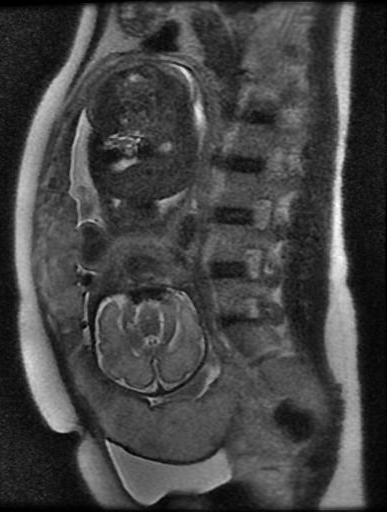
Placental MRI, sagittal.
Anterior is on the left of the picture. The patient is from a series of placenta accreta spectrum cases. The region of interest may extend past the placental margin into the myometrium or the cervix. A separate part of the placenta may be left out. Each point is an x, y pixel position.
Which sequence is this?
Single-shot TSE.
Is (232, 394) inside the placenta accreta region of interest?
Yes, it lies within the region.
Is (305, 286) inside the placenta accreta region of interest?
No, it is outside.